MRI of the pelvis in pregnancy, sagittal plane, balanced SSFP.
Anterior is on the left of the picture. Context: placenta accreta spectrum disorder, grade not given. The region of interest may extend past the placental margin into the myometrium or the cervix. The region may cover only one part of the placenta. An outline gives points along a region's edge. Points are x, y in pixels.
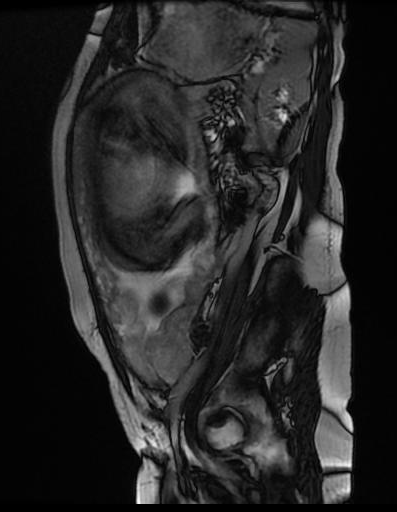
The placental region of interest fills about 3% of the picture.
Position of the placental region of interest: outline 208,247 215,247 219,268 190,325 190,359 167,388 149,385 136,375 119,352 105,318 100,287 105,279 113,285 130,288 136,300 134,319 145,324 146,331 153,332 170,312 183,303 193,256.